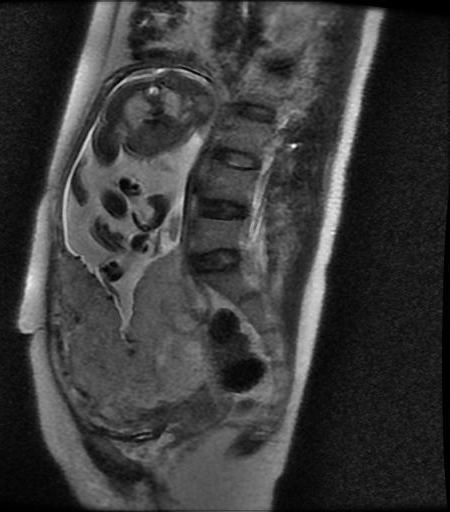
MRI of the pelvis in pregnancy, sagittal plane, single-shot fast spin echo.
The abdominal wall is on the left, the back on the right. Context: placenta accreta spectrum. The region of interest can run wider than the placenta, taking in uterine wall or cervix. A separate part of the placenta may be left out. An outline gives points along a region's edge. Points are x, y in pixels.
Position of the placenta accreta region of interest: outline 59,243 109,293 128,348 134,344 139,279 158,259 180,250 210,378 226,403 213,420 183,434 174,422 125,430 85,410 66,377 57,340.
The region spans about 35% of the picture's height. It fills about 9% of the picture.